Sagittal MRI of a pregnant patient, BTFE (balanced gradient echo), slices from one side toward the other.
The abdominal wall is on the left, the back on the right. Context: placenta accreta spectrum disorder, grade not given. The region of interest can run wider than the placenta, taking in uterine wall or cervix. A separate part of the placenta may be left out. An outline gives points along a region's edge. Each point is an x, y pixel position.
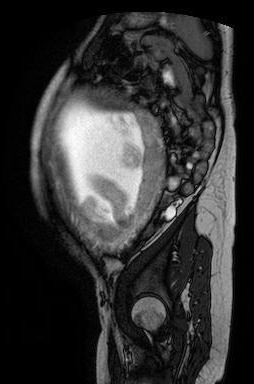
Image 1: placenta accreta region of interest, outline 136,107 156,118 163,146 165,178 141,232 112,251 92,245 73,224 70,208 88,220 111,223 116,227 127,223 135,212 144,177 145,150.
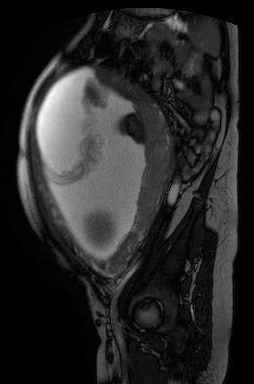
Image 2: region of interest, outline 148,100 155,102 167,121 175,155 170,182 149,230 130,264 114,276 105,276 95,268 115,253 135,225 146,168 146,130 136,101.
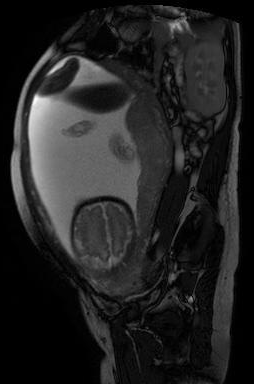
Image 3: region of interest, outline 150,86 171,138 171,166 156,201 138,290 109,295 94,289 80,268 110,275 128,262 137,242 137,196 144,161 126,123 135,100.
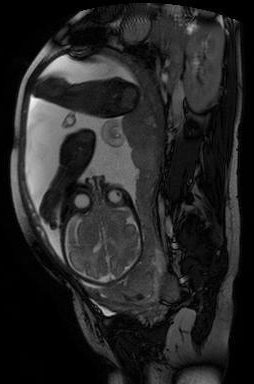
Image 4: region of interest, outline 147,90 160,99 165,120 158,179 158,219 169,268 160,286 163,308 154,317 142,320 129,311 100,304 86,288 117,284 138,261 144,236 136,184 139,171 134,162 131,140 122,125.
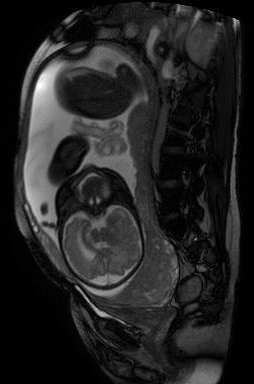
Image 5: region of interest, outline 150,103 158,107 148,162 154,208 173,246 178,270 169,299 176,309 168,323 153,331 101,309 89,294 115,298 136,278 144,261 148,241 136,197 137,164 129,142 129,119.
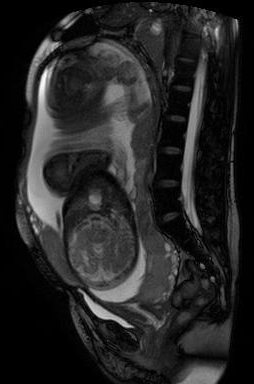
Image 6: region of interest, outline 46,228 52,229 59,236 71,270 85,286 69,285 50,266 41,248 41,240.
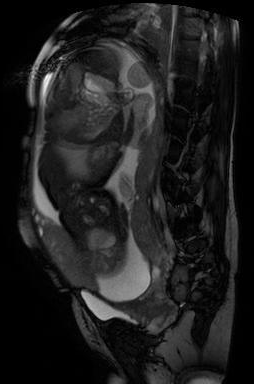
Image 7: region of interest, outline 45,221 67,233 75,245 79,261 90,273 98,294 106,300 73,284 64,274 40,237.
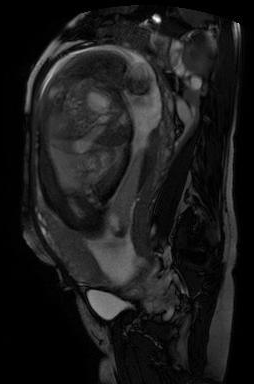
Image 8: region of interest, outline 167,118 173,125 173,145 148,215 147,229 147,243 154,258 156,281 146,293 135,295 94,288 77,282 44,237 37,219 39,211 43,206 79,239 97,267 113,285 125,286 133,281 145,269 148,259 140,253 133,242 132,220 142,189 154,167 162,121.
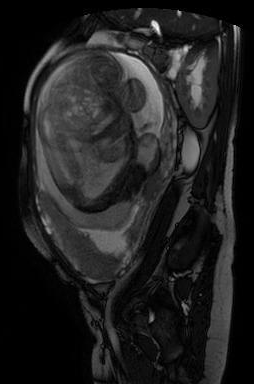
Image 9: region of interest, outline 168,124 175,127 175,159 139,248 125,272 109,282 96,284 84,279 68,264 42,227 36,200 39,187 50,203 95,248 118,256 128,248 131,222 149,181 160,168 161,137.
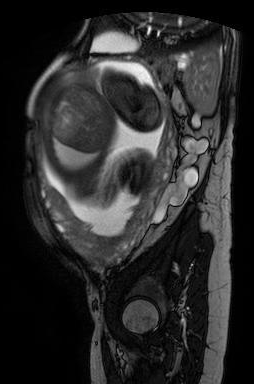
Image 10: region of interest, outline 167,140 171,159 169,175 146,229 119,264 98,270 78,255 57,231 50,212 51,188 93,235 121,237 151,181 157,153.